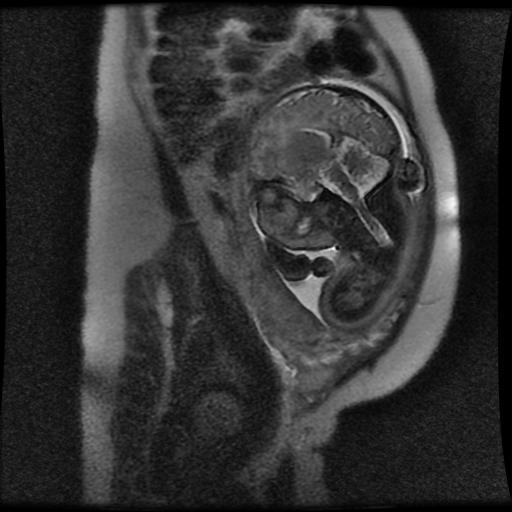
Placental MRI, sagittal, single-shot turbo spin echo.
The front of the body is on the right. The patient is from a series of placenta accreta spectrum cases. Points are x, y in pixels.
Subcutaneous fat: (139, 157), (123, 242) and (400, 361).
Placenta: (266, 273).
Gluteal muscle: (139, 391) and (163, 466).
Hip or thigh muscle: (216, 460).